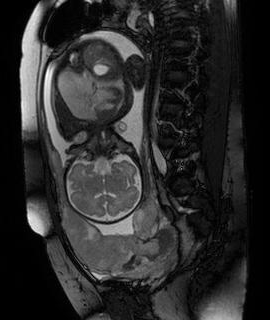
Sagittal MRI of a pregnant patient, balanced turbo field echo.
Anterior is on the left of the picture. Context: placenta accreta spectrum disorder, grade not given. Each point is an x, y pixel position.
Position of the maternal bowel: (56, 30).
Position of the fetal trunk: (93, 55).
Position of the fetal brain: (86, 186).
Position of the placenta: (73, 221) and (166, 237).